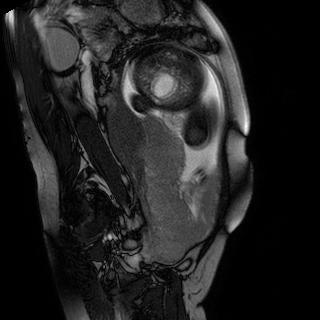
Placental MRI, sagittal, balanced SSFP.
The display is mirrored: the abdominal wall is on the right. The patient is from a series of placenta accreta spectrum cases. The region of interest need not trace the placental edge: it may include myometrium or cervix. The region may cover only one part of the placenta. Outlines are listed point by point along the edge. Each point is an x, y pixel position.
- The region of interest for placenta accreta spans about 55% of the picture's height.
- It takes up about 9% of the picture's area.
Position of the region of interest for placenta accreta: outline (117, 93) (107, 121) (110, 146) (136, 189) (145, 217) (146, 259) (175, 262) (213, 228) (219, 175) (215, 170) (210, 177) (197, 219) (178, 188) (184, 162) (180, 140) (150, 116) (136, 115).